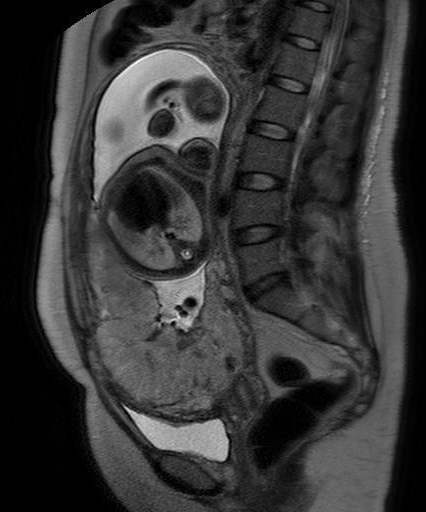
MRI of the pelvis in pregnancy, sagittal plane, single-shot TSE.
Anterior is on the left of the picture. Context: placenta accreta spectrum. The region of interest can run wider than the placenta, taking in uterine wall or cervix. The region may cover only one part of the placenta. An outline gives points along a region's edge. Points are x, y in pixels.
The region of interest for placenta accreta fills about 10% of the picture. From top to bottom the region covers roughly 45% of the picture.
{"region of interest for placenta accreta": "outline (83, 193) (116, 263) (155, 289) (150, 336) (166, 326) (188, 332) (205, 300) (209, 265) (225, 245) (234, 298) (249, 323) (253, 373) (267, 393) (248, 420) (226, 429) (222, 418) (150, 418) (109, 389) (80, 325) (72, 267) (69, 224)"}